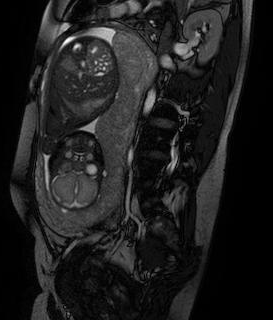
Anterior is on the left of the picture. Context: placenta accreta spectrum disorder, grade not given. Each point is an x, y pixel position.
Sagittal MRI of a pregnant patient, balanced turbo field echo.
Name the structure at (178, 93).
Iliopsoas muscle.
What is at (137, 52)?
Placenta.
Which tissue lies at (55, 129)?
Fetal limb.
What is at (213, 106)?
Paraspinal muscle.
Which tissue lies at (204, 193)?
Subcutaneous fat.